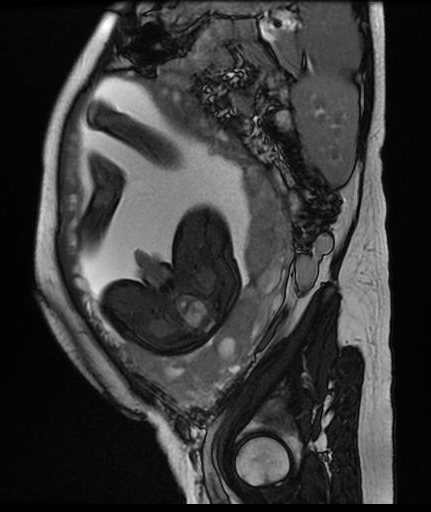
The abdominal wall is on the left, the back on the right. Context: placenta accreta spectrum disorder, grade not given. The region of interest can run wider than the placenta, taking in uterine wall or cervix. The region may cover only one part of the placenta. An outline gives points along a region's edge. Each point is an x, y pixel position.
MRI of the pelvis in pregnancy, sagittal plane, balanced turbo field echo.
Position of the region of interest for placenta accreta: outline 149,85 191,97 261,160 287,207 293,244 284,298 227,387 225,396 189,405 135,368 122,346 134,344 154,357 186,357 195,354 225,330 250,277 247,249 254,233 255,212 247,188 246,170 238,161 222,154 208,139 182,128 166,115.
The region spans about 60% of the picture's height. At its thickest the region measures about 15% of its long extent.